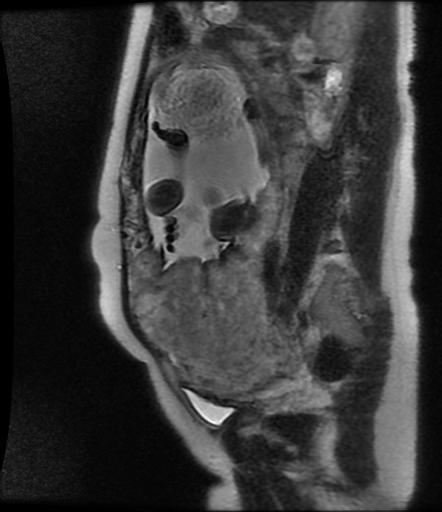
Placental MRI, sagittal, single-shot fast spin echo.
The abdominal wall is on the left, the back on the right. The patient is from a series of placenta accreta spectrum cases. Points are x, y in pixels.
Position of the paraspinal muscle: (374, 143).
Position of the amniotic fluid: (213, 161).
Position of the fetal limb: (167, 195).
Position of the iliopsoas muscle: (313, 210).
Position of the placenta: (253, 305) and (185, 327).
Position of the subcutaneous fat: (393, 420).
Position of the gluteal muscle: (354, 451).